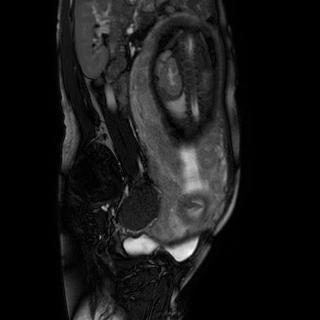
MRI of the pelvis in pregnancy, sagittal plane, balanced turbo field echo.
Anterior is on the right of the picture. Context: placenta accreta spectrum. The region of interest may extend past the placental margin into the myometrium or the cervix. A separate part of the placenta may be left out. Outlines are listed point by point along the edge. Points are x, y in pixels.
Region of interest for placenta accreta: outline (152, 30) (133, 60) (130, 70) (130, 103) (150, 181) (162, 196) (158, 217) (148, 230) (154, 239) (168, 241) (180, 239) (189, 232) (179, 227) (172, 217) (174, 202) (181, 190) (182, 167) (159, 125) (148, 86) (147, 68) (156, 34).
- The region is at most about 15% as thick as it is long.